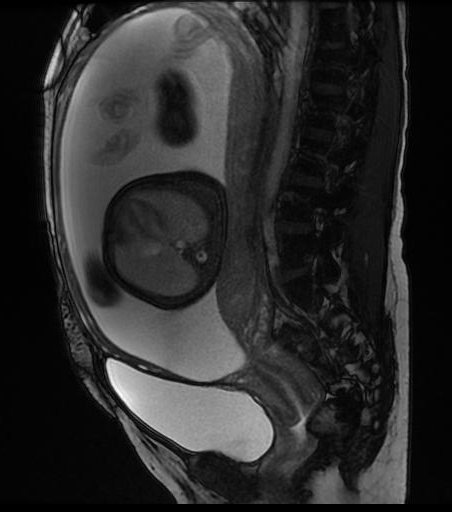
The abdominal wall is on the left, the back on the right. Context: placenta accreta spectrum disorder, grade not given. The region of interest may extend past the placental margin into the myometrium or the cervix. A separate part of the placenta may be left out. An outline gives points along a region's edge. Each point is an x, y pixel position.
Sagittal MRI of the gravid uterus, balanced steady-state free precession.
Position of the placental region of interest: outline 193,3 230,6 257,40 270,75 276,101 274,130 260,191 260,235 271,293 269,337 298,358 321,389 317,405 304,420 288,423 262,397 223,382 243,371 250,358 225,321 216,294 229,244 227,127 234,56 232,45 216,25 187,5.
At its thickest the region measures about 15% of its long extent. From top to bottom the region covers roughly 80% of the picture.